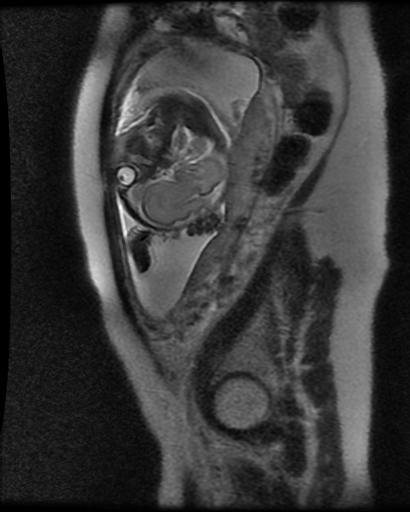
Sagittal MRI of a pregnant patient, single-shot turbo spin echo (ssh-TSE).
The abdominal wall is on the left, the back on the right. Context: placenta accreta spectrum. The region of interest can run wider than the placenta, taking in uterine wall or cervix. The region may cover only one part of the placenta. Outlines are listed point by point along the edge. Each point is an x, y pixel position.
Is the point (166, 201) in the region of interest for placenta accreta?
No, it is outside.
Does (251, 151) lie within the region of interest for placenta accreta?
Yes, it is inside.
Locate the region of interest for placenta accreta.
Region of interest for placenta accreta: outline (261, 87) (275, 105) (277, 133) (249, 215) (192, 336) (182, 342) (157, 339) (153, 337) (171, 317) (205, 247) (228, 219) (230, 158) (244, 132) (245, 113).